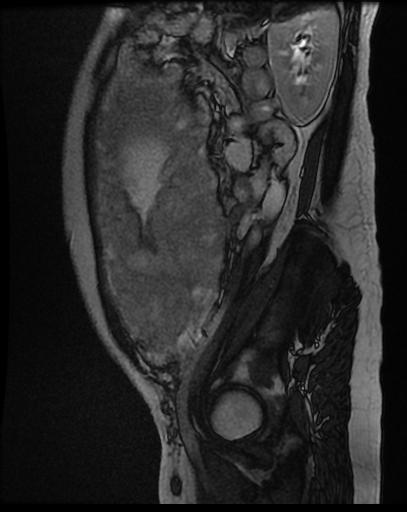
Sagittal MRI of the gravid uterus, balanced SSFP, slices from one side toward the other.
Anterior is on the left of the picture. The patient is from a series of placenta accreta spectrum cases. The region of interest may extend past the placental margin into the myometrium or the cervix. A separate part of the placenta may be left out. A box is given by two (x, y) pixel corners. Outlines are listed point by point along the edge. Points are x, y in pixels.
Image 1: placenta accreta region of interest, box (93, 96)-(222, 366).
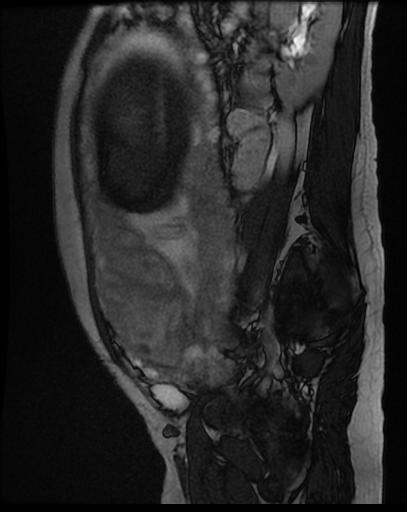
Image 2: region of interest, outline (198, 143) (210, 148) (233, 217) (231, 306) (239, 339) (221, 349) (234, 371) (200, 387) (145, 383) (100, 307) (87, 197) (116, 212) (146, 252) (169, 260) (181, 314) (196, 324) (197, 241) (186, 157).
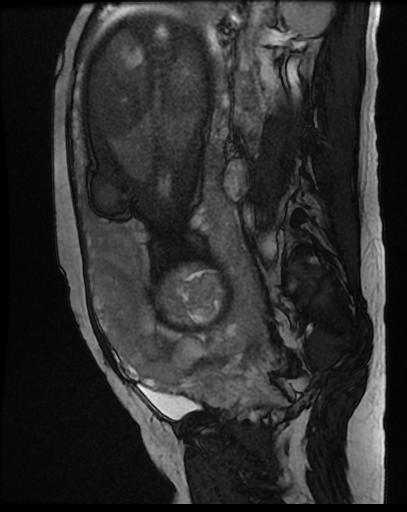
Image 3: region of interest, outline (215, 141) (221, 145) (222, 191) (261, 282) (265, 322) (275, 348) (268, 382) (284, 403) (206, 407) (184, 395) (143, 386) (127, 374) (96, 319) (85, 264) (85, 230) (78, 212) (81, 196) (103, 221) (129, 228) (136, 235) (145, 257) (153, 328) (161, 341) (197, 337) (204, 343) (233, 311) (232, 278) (217, 252) (206, 216).
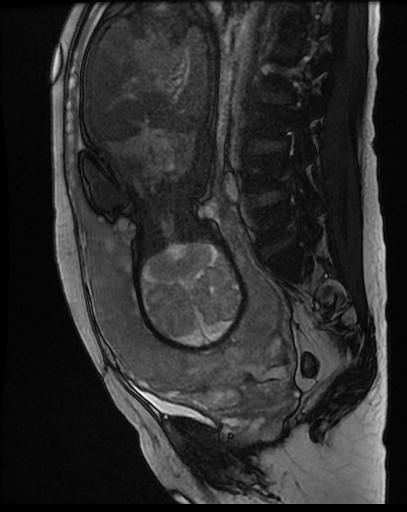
Image 4: region of interest, outline (71, 163) (93, 215) (122, 228) (134, 300) (148, 330) (164, 347) (194, 359) (218, 355) (246, 315) (247, 280) (220, 217) (234, 208) (256, 262) (286, 303) (292, 402) (271, 418) (218, 421) (162, 400) (129, 377) (93, 318) (69, 195).
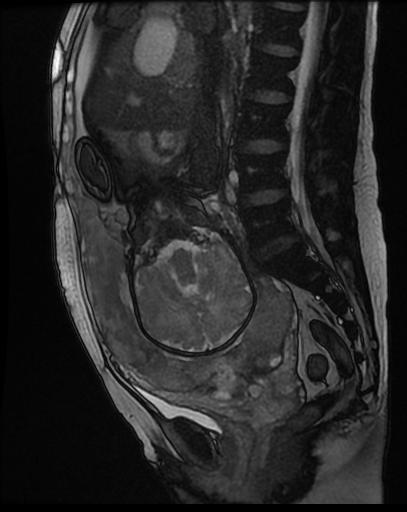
Image 5: region of interest, outline (69, 191) (93, 200) (98, 226) (125, 249) (123, 300) (137, 327) (160, 351) (178, 359) (205, 358) (236, 344) (253, 323) (260, 298) (220, 197) (234, 211) (252, 260) (290, 293) (298, 345) (298, 401) (292, 411) (268, 427) (251, 429) (216, 412) (173, 403) (123, 377) (94, 321).
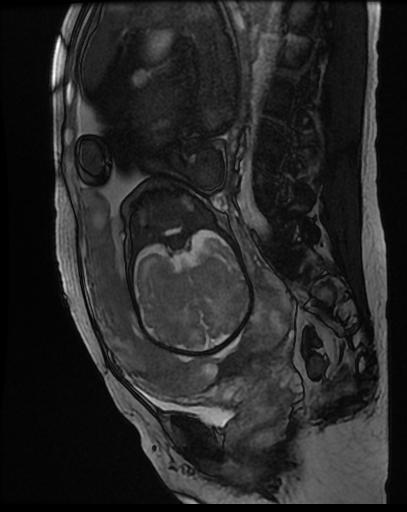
Image 6: region of interest, outline (84, 189) (104, 195) (113, 217) (119, 219) (120, 258) (133, 321) (153, 347) (182, 360) (222, 359) (238, 347) (251, 320) (256, 289) (236, 234) (232, 207) (236, 208) (247, 234) (272, 262) (292, 298) (288, 364) (299, 379) (299, 398) (285, 419) (257, 420) (244, 410) (179, 405) (152, 397) (134, 383) (109, 347) (86, 292) (80, 235).
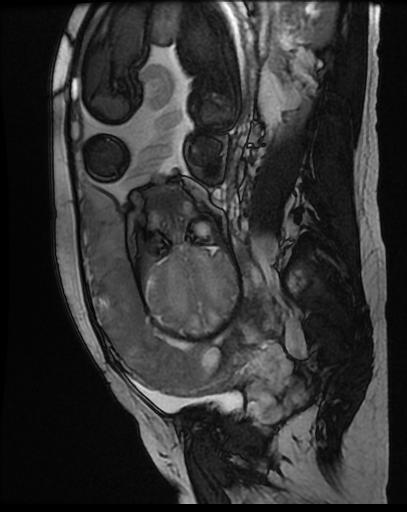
Image 7: region of interest, outline (89, 185) (106, 191) (118, 208) (124, 257) (149, 332) (183, 350) (216, 341) (234, 321) (244, 293) (237, 237) (247, 245) (283, 325) (278, 339) (287, 362) (269, 383) (180, 398) (141, 385) (120, 364) (99, 327) (82, 252) (80, 196).
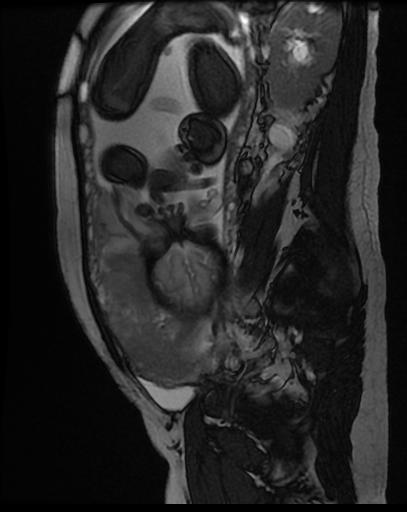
Image 8: region of interest, outline (96, 189) (133, 234) (149, 290) (162, 307) (181, 319) (211, 320) (218, 364) (197, 384) (162, 387) (133, 375) (100, 309) (89, 267) (89, 199).
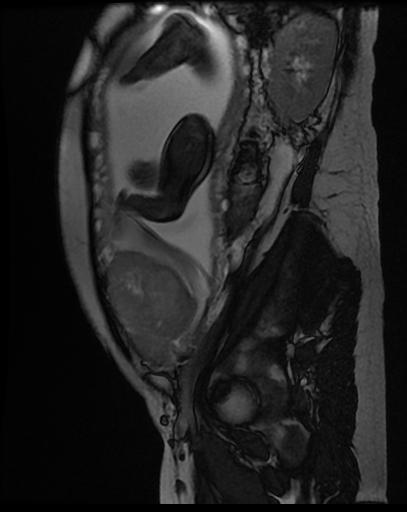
Image 9: region of interest, box (104, 211)-(207, 370).